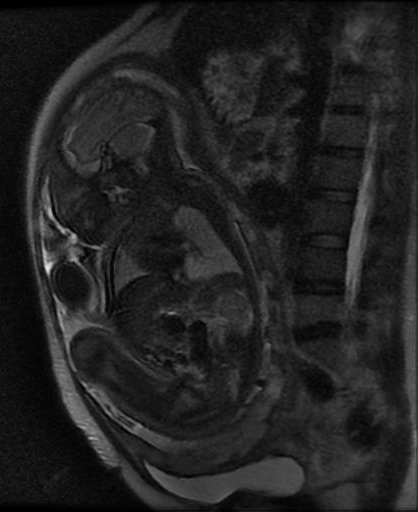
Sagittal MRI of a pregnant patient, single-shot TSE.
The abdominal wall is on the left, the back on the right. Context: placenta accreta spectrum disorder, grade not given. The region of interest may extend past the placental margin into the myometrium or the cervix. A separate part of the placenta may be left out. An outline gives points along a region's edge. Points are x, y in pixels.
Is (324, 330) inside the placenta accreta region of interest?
No, it is outside.
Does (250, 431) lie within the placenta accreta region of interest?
Yes, it is inside.
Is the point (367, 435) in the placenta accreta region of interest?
No.
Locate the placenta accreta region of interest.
Placenta accreta region of interest: outline (277, 358) (293, 375) (291, 395) (282, 419) (275, 432) (257, 450) (229, 466) (203, 473) (175, 475) (147, 462) (111, 426) (164, 450) (204, 447) (252, 407) (267, 385).